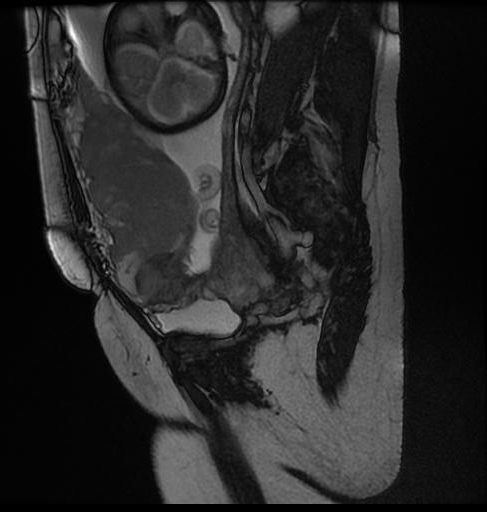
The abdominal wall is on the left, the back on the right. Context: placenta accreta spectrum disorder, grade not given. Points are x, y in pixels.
Sagittal MRI of a pregnant patient, balanced steady-state free precession.
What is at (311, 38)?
Paraspinal muscle.
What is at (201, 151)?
Amniotic fluid.
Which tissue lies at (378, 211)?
Subcutaneous fat.
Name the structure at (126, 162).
Placenta.
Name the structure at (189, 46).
Fetal brain.